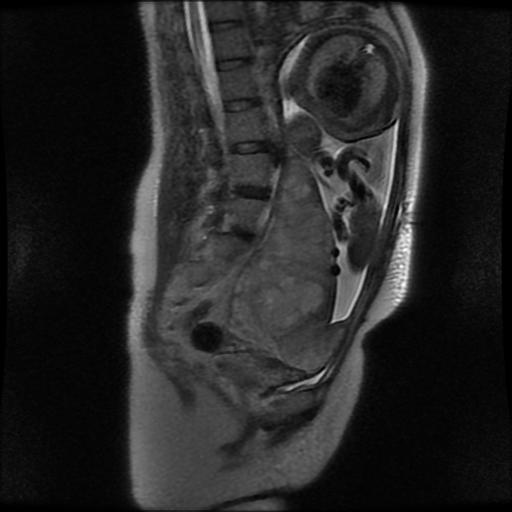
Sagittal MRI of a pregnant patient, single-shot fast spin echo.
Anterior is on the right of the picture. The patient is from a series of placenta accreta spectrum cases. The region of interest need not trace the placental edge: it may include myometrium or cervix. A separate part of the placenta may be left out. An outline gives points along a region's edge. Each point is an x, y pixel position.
Position of the placental region of interest: outline 292,156 283,160 268,230 231,298 236,333 266,352 221,357 215,367 236,387 274,387 313,376 348,324 328,324 329,224 312,174.
At its thickest the region measures about 40% of its long extent.